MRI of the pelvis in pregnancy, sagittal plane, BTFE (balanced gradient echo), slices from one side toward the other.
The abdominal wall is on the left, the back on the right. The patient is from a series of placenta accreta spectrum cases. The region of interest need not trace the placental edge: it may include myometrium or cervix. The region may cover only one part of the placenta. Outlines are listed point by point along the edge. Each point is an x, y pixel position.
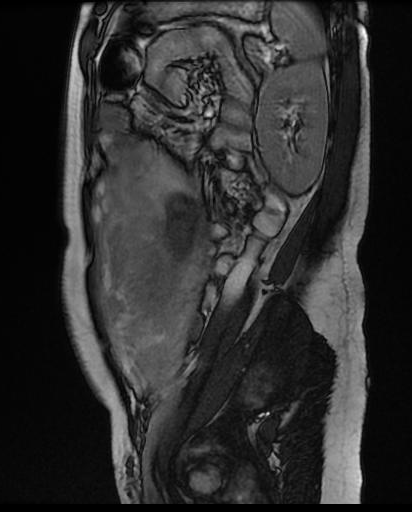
Image 1: region of interest for placenta accreta, outline 143,145 146,199 164,248 176,261 202,255 170,372 160,372 106,324 99,295 93,202 109,173.
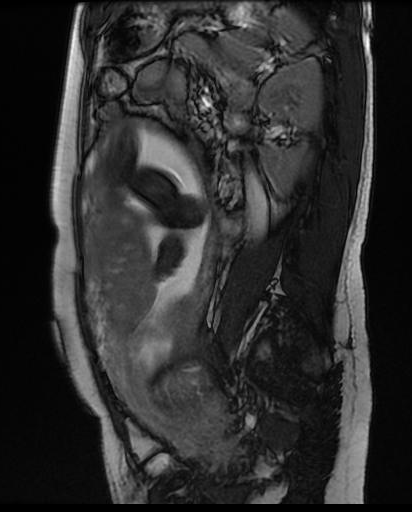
Image 2: region of interest, outline 110,194 142,231 150,259 151,290 145,313 131,335 139,389 151,413 169,420 187,420 222,398 222,422 202,438 168,435 147,427 108,387 86,295 82,244 87,226.
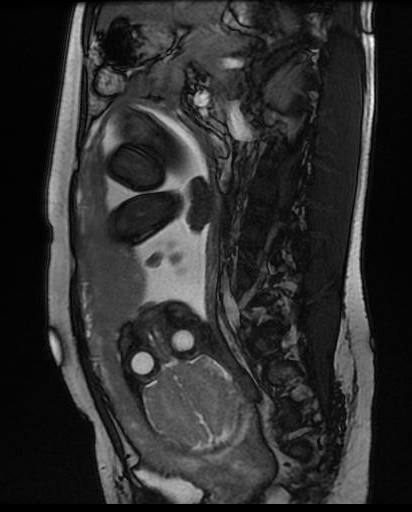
Image 3: region of interest, outline 97,136 97,180 106,231 141,269 137,287 113,333 114,358 129,397 159,444 187,459 227,459 240,453 254,431 257,415 269,439 275,469 250,483 215,488 149,468 120,424 96,373 78,254 77,176 82,157.
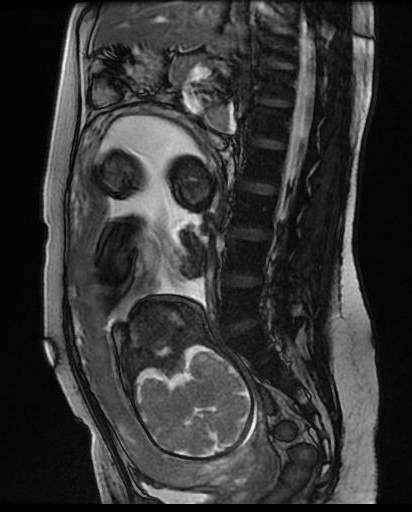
Image 4: region of interest, outline 102,205 89,259 96,302 123,403 148,444 165,455 192,463 220,464 244,451 264,428 276,447 280,463 280,470 271,481 231,492 177,489 152,482 136,468 119,443 77,352 66,268 71,241 89,225 92,213.
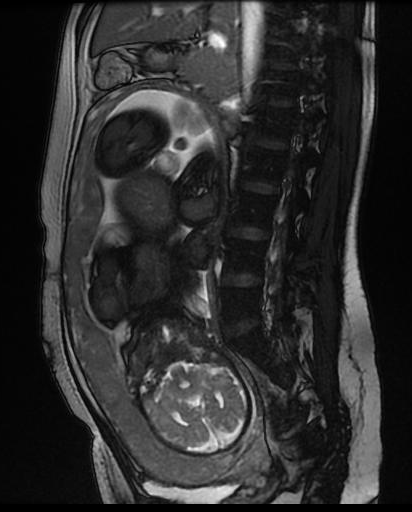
Image 5: region of interest, outline 97,115 89,150 90,167 102,208 90,236 80,284 87,319 97,335 112,347 123,387 146,434 173,461 212,462 230,457 261,436 249,453 225,475 199,489 173,489 150,480 134,461 116,426 93,395 66,324 65,223 72,197 72,173 82,142.
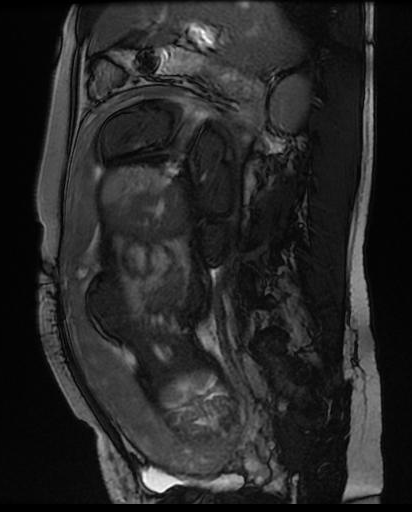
Image 6: region of interest, outline 92,123 96,186 77,279 81,305 94,337 121,361 152,416 175,440 193,446 214,445 247,427 230,464 212,481 178,480 150,460 102,406 74,357 62,300 64,201 74,147.
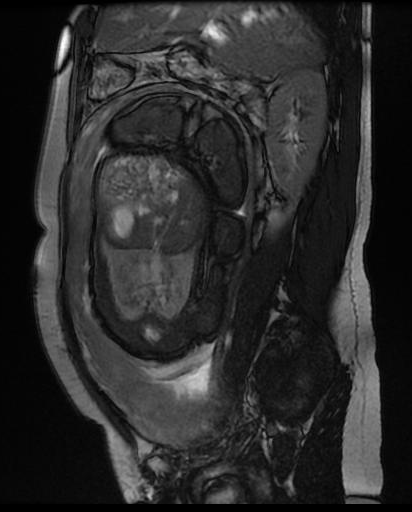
Image 7: region of interest, outline 93,148 96,148 86,191 80,291 108,345 145,378 189,404 225,402 221,423 213,435 191,446 161,445 139,434 110,403 89,371 76,340 68,303 66,267 70,176 81,154.
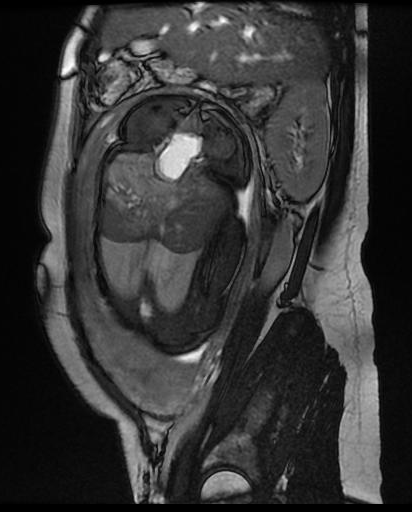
Image 8: region of interest, outline 93,137 104,137 93,169 89,196 89,270 103,311 125,335 163,359 186,366 214,367 192,401 179,414 145,414 131,404 93,355 80,319 76,290 77,177 82,154.
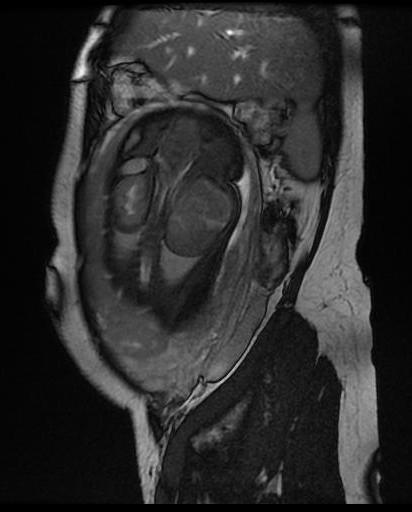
Image 9: region of interest, outline 110,153 105,171 104,261 113,291 132,311 146,317 158,335 185,334 208,318 235,255 195,374 177,396 162,399 116,370 95,325 84,277 87,194 91,168.